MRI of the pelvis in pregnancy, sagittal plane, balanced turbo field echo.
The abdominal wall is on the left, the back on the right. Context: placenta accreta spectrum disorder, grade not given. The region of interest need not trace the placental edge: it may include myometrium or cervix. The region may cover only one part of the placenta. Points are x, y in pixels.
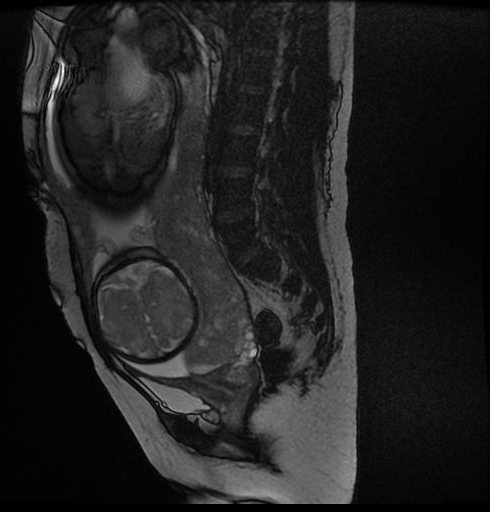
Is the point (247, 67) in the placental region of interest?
No, it is outside.
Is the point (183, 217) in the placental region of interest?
Yes, it is inside.
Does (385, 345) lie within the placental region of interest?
No, it lies outside the region.